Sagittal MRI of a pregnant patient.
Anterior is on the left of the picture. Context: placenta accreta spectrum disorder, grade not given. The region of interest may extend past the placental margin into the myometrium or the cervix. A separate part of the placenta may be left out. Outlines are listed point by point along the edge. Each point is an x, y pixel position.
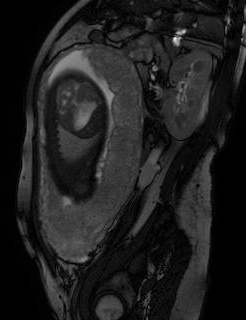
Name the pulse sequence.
Balanced steady-state free precession.
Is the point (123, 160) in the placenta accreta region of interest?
Yes, it lies within the region.
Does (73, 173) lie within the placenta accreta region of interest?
No, it lies outside the region.
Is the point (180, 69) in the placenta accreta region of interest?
No, it is outside.
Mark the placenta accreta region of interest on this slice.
Placenta accreta region of interest: outline (94, 43) (115, 47) (127, 54) (136, 67) (141, 93) (141, 157) (133, 188) (105, 237) (85, 262) (67, 262) (54, 253) (43, 233) (39, 150) (41, 142) (49, 183) (61, 203) (84, 204) (98, 192) (115, 128) (113, 104) (117, 94) (91, 64) (89, 51).